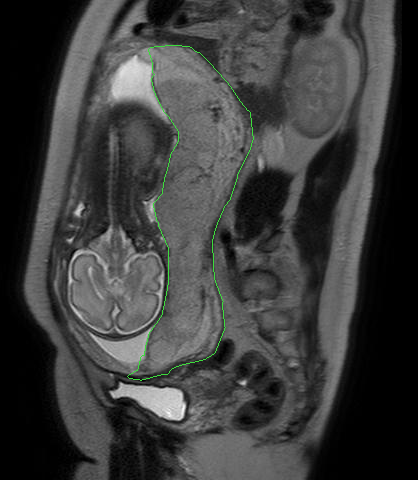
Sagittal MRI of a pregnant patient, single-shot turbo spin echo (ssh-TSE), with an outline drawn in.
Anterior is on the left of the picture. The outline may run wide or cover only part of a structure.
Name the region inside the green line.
The region of interest for placenta accreta. It takes up about 10% of the picture's area.